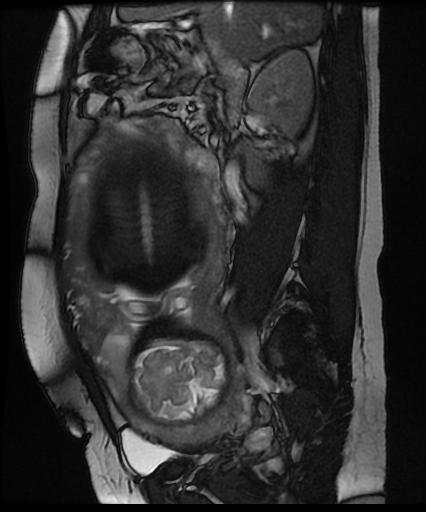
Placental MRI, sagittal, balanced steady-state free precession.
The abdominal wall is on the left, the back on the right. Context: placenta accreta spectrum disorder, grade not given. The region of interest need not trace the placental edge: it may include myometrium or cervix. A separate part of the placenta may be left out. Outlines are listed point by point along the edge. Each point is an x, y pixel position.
- The placental region of interest spans about 55% of the picture's height.
- It fills about 6% of the picture.
Position of the placental region of interest: outline (205, 176) (213, 186) (228, 219) (230, 255) (216, 303) (243, 363) (248, 390) (248, 410) (242, 430) (226, 441) (195, 449) (181, 449) (136, 433) (125, 422) (105, 383) (93, 367) (73, 322) (67, 297) (68, 230) (74, 198) (82, 177) (90, 275) (102, 302) (124, 331) (131, 406) (151, 425) (162, 429) (188, 428) (223, 398) (227, 371) (225, 346) (219, 337) (205, 326) (196, 308) (198, 279) (210, 254).